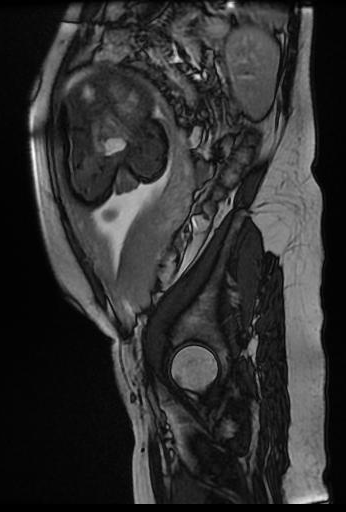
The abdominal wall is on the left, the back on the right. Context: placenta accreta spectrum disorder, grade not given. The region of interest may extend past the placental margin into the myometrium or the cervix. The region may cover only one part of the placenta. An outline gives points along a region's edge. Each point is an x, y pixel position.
Sagittal MRI of the gravid uterus, BTFE (balanced gradient echo).
Position of the placenta accreta region of interest: outline 55,152 65,197 86,213 100,236 106,247 115,281 123,245 135,219 146,204 191,197 187,210 159,263 150,298 139,307 130,326 123,323 71,225 58,192 54,170.
Measurements: The region fills about 4% of the picture.